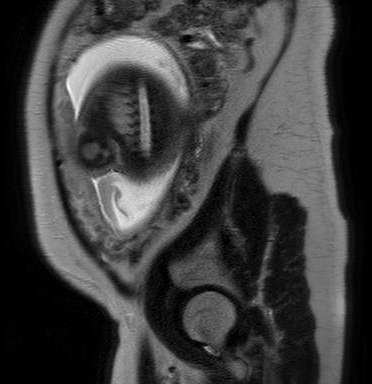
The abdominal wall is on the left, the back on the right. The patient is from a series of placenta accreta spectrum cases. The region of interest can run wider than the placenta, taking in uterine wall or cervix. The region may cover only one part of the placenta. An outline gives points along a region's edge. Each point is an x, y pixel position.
Placental MRI, sagittal, single-shot turbo spin echo (ssh-TSE).
Position of the region of interest for placenta accreta: outline (56, 78) (64, 87) (70, 102) (71, 135) (67, 154) (87, 176) (96, 205) (109, 231) (102, 239) (84, 235) (66, 198) (54, 155) (50, 119) (49, 90).
Measurements: The region fills about 2% of the picture.